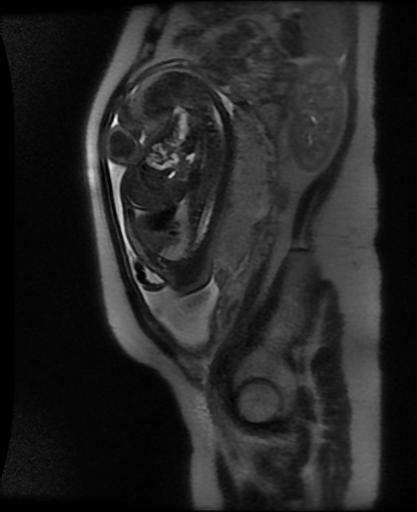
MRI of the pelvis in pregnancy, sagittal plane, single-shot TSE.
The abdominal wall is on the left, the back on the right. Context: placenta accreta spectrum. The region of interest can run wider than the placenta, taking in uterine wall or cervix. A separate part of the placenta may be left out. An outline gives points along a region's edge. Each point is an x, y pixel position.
The region of interest for placenta accreta fills about 3% of the picture. It is at most about 20% as thick as it is long.
Region of interest for placenta accreta: outline 244,98 274,147 276,180 265,218 249,252 234,279 222,292 214,266 218,238 234,187 237,141 234,104.